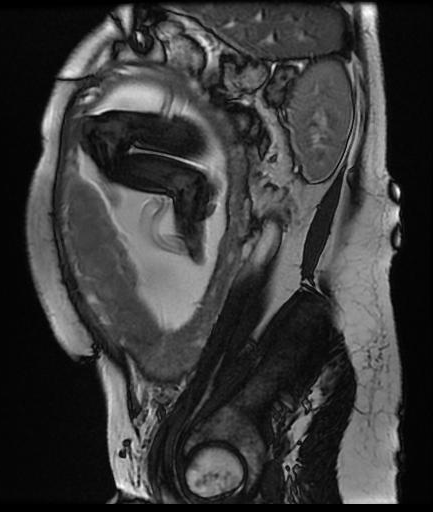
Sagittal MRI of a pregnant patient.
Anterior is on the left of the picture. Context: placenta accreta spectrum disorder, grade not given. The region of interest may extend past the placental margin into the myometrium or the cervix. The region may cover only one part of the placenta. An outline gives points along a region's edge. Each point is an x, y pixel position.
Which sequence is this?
Balanced turbo field echo.
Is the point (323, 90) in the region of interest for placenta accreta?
No, it lies outside the region.
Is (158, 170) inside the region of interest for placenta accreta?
No, it lies outside the region.
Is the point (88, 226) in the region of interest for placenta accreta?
Yes, it is inside.
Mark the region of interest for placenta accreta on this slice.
Region of interest for placenta accreta: outline (229, 131) (242, 145) (243, 193) (249, 209) (243, 248) (189, 373) (178, 380) (150, 376) (126, 347) (109, 335) (67, 267) (68, 200) (77, 174) (102, 200) (134, 268) (136, 294) (148, 313) (162, 328) (192, 323) (210, 283) (228, 216) (232, 168).